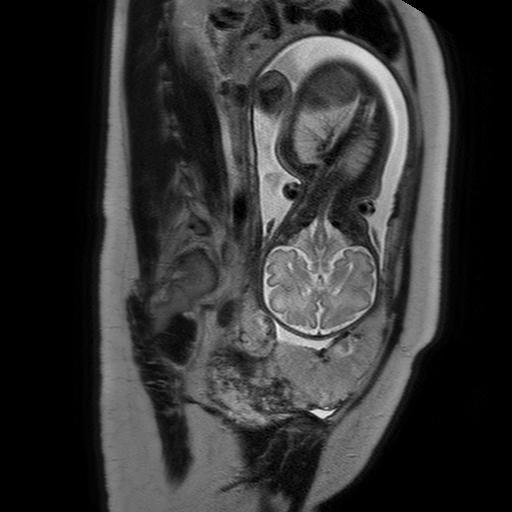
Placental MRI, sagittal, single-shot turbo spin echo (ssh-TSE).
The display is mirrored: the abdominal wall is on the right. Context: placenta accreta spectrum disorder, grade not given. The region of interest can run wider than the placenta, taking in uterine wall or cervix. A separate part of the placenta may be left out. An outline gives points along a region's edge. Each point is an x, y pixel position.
- The region of interest for placenta accreta fills about 5% of the picture.
Region of interest for placenta accreta: outline 259,214 251,230 237,320 220,347 214,371 228,387 267,408 329,407 354,393 379,346 387,323 396,226 376,303 322,353 276,340 258,300.